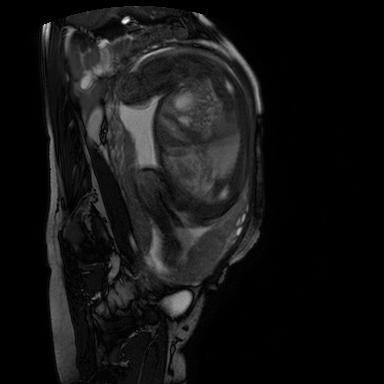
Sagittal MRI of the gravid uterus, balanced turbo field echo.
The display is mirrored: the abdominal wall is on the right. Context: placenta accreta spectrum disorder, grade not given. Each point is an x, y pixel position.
{"fetal trunk": "(230, 118)", "fetal limb": "(201, 212)", "placenta": "(141, 228)"}